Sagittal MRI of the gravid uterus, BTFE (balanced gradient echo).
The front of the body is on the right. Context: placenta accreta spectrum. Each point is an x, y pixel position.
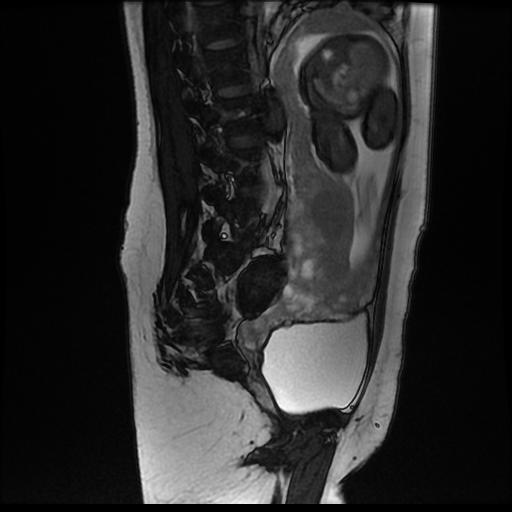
Fetal limb: (387, 114) and (333, 134).
Placenta: (330, 210) and (334, 288).
Maternal bladder: (338, 362) and (297, 385).
Subcutaneous fat: (169, 470).